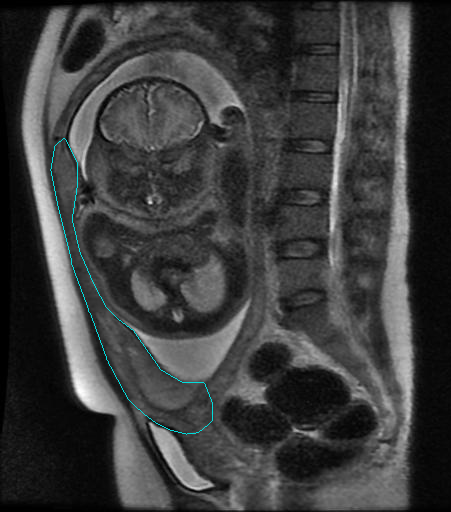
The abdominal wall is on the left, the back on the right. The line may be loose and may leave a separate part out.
Sagittal MRI of the gravid uterus, single-shot TSE, with an outline drawn in.
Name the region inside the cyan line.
The placental region of interest. It is at most about 15% as thick as it is long. It takes up about 4% of the picture's area.